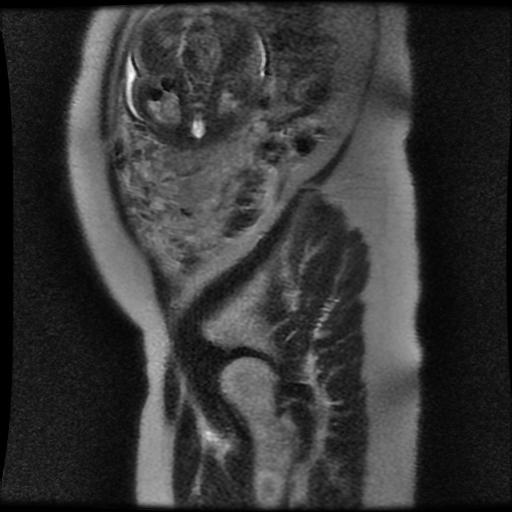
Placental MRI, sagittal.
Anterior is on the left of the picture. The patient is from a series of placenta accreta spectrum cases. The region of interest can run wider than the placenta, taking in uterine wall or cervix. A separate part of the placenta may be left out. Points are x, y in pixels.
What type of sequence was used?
Single-shot turbo spin echo (ssh-TSE).
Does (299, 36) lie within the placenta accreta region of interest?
No, it lies outside the region.
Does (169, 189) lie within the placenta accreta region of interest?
Yes.